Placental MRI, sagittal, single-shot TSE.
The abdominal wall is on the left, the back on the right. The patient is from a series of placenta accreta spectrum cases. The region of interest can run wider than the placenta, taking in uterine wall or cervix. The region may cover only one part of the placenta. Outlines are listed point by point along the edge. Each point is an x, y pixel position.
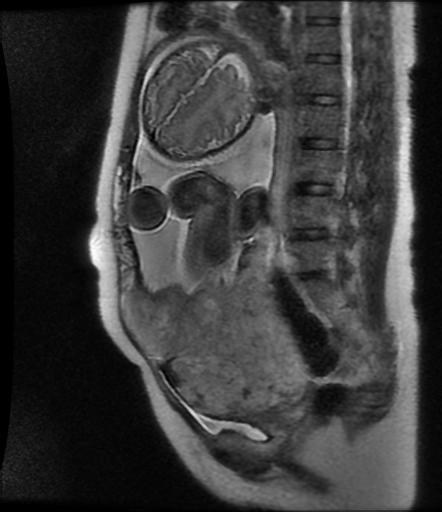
The placenta accreta region of interest spans about 40% of the picture's height. At its thickest the region measures about 60% of its long extent.
Position of the placenta accreta region of interest: outline (265, 229) (274, 231) (275, 243) (269, 287) (306, 371) (304, 394) (259, 421) (201, 415) (137, 347) (118, 310) (136, 284) (151, 299) (178, 285) (187, 296) (204, 282) (233, 289) (244, 254).